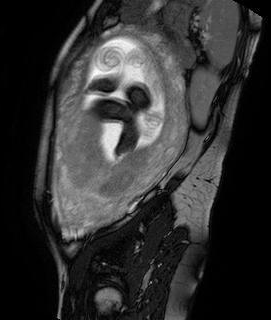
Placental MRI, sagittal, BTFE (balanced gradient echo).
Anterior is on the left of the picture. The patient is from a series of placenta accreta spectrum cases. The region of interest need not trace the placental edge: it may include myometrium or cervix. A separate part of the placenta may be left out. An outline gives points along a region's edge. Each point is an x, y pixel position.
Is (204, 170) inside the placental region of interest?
No, it is outside.
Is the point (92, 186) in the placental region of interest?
Yes, it is inside.
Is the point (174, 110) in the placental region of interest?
No, it is outside.
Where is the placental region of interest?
Placental region of interest: outline 65,108 93,113 99,127 101,154 107,162 131,150 156,148 154,179 135,211 91,237 72,242 62,237 51,190 55,122.